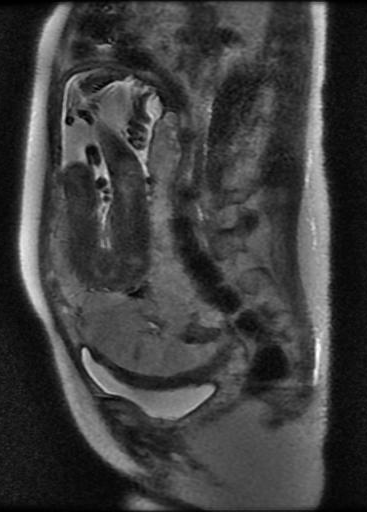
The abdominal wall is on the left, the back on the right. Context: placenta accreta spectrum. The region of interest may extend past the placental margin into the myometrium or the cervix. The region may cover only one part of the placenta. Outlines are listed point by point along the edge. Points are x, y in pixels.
Sagittal MRI of a pregnant patient, single-shot turbo spin echo (ssh-TSE).
The placental region of interest fills about 11% of the picture.
Placental region of interest: outline (165, 113) (175, 113) (181, 148) (170, 200) (176, 252) (188, 282) (234, 336) (231, 361) (201, 386) (184, 389) (139, 387) (116, 378) (72, 337) (48, 289) (42, 247) (54, 162) (70, 271) (87, 290) (141, 290) (149, 273) (153, 214) (148, 158).